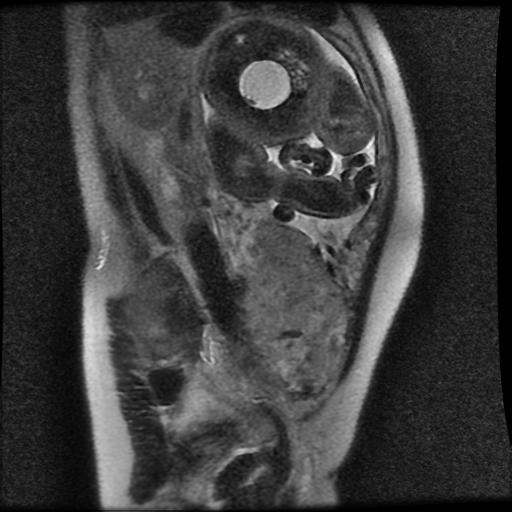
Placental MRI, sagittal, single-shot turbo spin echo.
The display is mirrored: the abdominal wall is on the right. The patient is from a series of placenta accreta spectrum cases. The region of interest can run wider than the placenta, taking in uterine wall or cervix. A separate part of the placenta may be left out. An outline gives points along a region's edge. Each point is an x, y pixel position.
- The placental region of interest spans about 35% of the picture's height.
- It takes up about 6% of the picture's area.
Position of the placental region of interest: outline 265,224 250,226 232,242 227,276 266,382 309,392 336,378 346,361 353,322 344,279 301,233.